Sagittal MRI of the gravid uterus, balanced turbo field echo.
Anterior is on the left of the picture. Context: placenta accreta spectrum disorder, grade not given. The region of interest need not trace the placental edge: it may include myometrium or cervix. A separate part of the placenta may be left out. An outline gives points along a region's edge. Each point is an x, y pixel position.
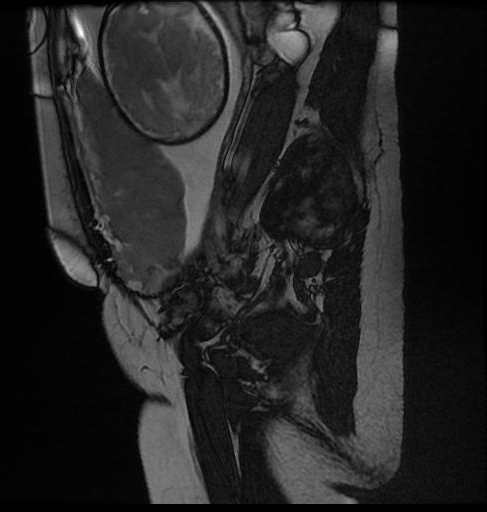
- From top to bottom the placental region of interest covers roughly 45% of the picture.
- It fills about 6% of the picture.
Placental region of interest: outline 82,66 112,107 181,174 187,230 178,276 164,291 127,288 112,245 99,230 70,112.